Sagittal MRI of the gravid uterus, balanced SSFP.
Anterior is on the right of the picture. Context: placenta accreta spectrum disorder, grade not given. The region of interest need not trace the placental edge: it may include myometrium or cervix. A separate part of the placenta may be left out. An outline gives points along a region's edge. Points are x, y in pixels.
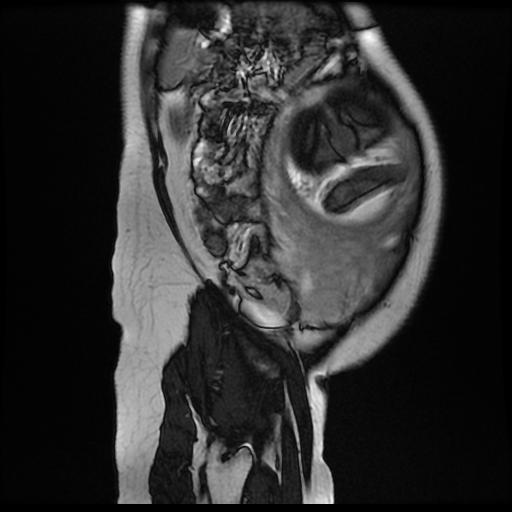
- From top to bottom the placental region of interest covers roughly 45% of the picture.
- It fills about 6% of the picture.
Position of the placental region of interest: outline 288,109 276,116 262,147 268,256 286,279 301,326 334,326 390,282 412,229 418,156 410,136 405,187 379,222 363,230 333,226 308,211 283,173.